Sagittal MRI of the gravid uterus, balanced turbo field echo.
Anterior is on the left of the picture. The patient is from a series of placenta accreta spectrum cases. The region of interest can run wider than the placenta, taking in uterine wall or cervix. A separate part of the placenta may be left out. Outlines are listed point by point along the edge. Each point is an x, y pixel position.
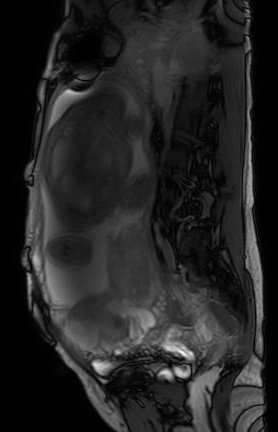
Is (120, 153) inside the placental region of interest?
No.
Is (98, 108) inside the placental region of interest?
No, it is outside.
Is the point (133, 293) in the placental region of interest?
Yes, it is inside.
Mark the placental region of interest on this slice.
Placental region of interest: outline 141,221 149,222 170,316 187,332 185,350 177,354 158,347 88,358 68,349 53,324 51,307 70,308 80,298 106,292 108,245.